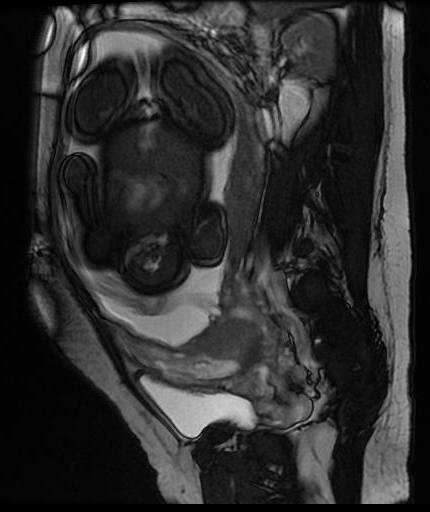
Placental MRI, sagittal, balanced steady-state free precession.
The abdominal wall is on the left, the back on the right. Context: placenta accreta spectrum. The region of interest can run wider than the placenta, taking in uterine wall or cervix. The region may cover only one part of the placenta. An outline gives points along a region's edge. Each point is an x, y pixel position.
{"placental region of interest": "outline 224,73 249,94 264,135 267,166 246,242 247,270 273,320 274,341 264,381 189,386 133,361 106,319 177,346 220,310 230,250 224,197 237,149 233,89"}
The region is at most about 25% as thick as it is long.